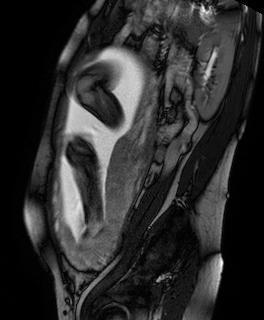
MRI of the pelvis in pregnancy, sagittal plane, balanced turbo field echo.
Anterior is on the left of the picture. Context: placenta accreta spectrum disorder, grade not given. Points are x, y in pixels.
Maternal bowel: (103, 26), (194, 29) and (175, 57).
Amniotic fluid: (118, 67).
Placenta: (126, 151) and (115, 206).
Fetal limb: (86, 159).
Iliopsoas muscle: (156, 192).